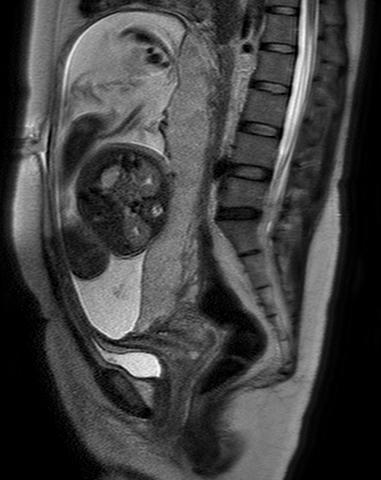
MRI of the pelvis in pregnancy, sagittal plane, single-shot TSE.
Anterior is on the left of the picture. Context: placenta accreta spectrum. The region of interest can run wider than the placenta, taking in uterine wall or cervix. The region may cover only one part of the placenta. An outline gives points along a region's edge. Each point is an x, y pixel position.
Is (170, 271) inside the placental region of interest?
Yes.
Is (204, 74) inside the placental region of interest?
Yes, it is inside.
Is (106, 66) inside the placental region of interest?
No.
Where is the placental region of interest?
Placental region of interest: outline 195,24 218,50 229,79 198,248 196,303 218,334 210,352 190,361 122,342 133,336 139,317 146,252 169,224 174,203 163,122 181,83 181,46.